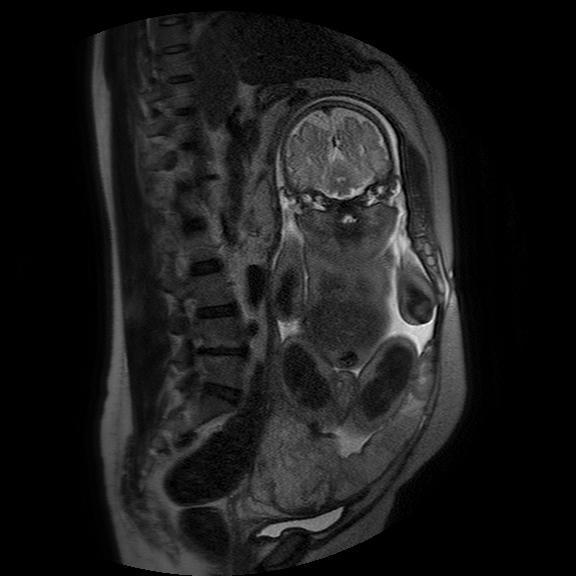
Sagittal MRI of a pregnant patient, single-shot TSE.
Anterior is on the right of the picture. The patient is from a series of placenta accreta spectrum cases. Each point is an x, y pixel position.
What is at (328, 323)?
Fetal trunk.
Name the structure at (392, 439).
Placenta.
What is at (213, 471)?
Rectum or sigmoid colon.
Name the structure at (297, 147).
Fetal brain.